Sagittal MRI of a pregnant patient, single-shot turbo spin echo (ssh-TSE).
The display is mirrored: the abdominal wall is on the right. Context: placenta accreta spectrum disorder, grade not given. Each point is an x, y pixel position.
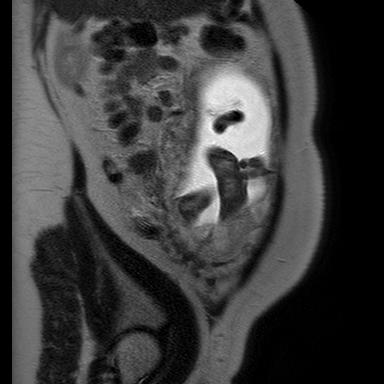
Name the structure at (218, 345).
Subcutaneous fat.
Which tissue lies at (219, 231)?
Placenta.
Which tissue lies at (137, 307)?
Hip bone.
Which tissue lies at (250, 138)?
Amniotic fluid.
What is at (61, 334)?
Gluteal muscle.